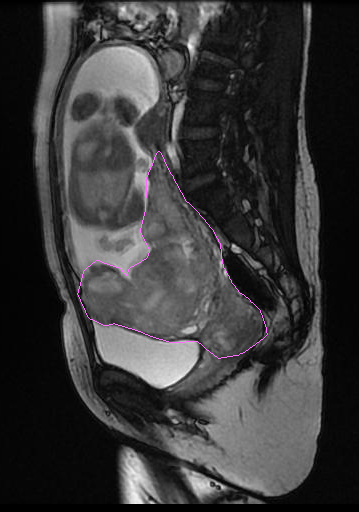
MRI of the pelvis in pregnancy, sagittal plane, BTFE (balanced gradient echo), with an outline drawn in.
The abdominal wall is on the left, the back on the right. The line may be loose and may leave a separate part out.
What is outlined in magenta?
The placental region of interest. It spans about 40% of the picture's height. At its thickest the region measures about 45% of its long extent.